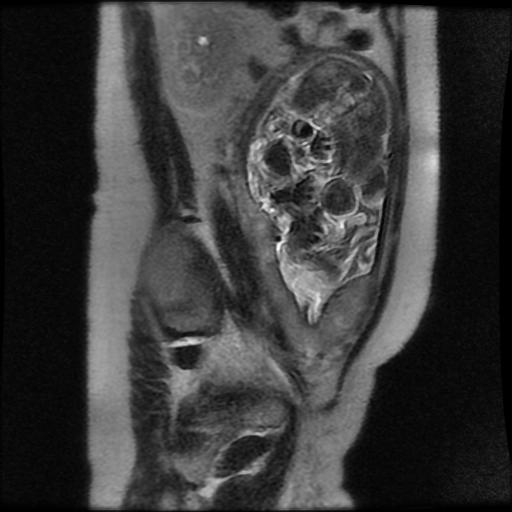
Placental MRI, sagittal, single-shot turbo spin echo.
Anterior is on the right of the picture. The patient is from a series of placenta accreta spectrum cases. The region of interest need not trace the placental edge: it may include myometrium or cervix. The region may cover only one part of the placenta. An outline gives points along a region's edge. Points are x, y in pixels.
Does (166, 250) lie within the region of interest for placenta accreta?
No.
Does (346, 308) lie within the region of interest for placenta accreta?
Yes.
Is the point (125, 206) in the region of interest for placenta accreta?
No, it lies outside the region.
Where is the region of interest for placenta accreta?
Region of interest for placenta accreta: outline (251, 206) (240, 215) (246, 250) (292, 365) (305, 377) (328, 371) (346, 352) (371, 306) (374, 276) (345, 284) (332, 295) (317, 326) (307, 327) (275, 267) (269, 217) (261, 208).